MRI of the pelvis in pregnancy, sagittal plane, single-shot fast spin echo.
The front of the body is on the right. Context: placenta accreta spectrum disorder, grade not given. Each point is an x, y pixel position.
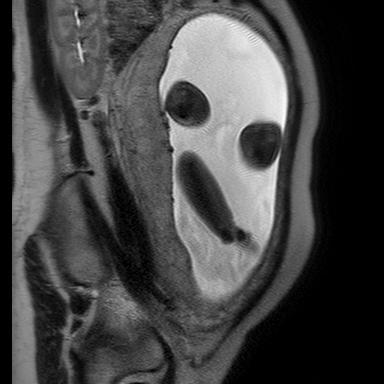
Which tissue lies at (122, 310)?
Hip bone.
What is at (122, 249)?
Iliopsoas muscle.
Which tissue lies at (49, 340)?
Gluteal muscle.
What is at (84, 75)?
Maternal kidney.
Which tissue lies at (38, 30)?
Paraspinal muscle.